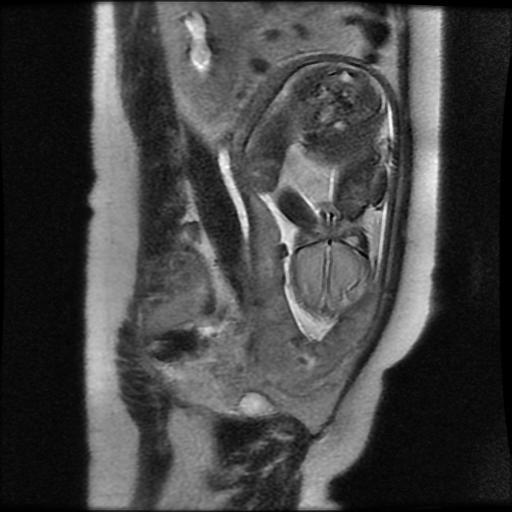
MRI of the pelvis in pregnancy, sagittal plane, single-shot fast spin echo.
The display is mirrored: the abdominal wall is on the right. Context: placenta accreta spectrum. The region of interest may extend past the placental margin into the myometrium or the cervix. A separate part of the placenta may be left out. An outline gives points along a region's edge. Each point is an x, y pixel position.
Position of the placental region of interest: outline 244,190 251,222 257,364 269,381 293,395 321,388 367,333 378,282 326,339 310,343 296,329 282,301 277,224 261,201.
The region spans about 40% of the picture's height.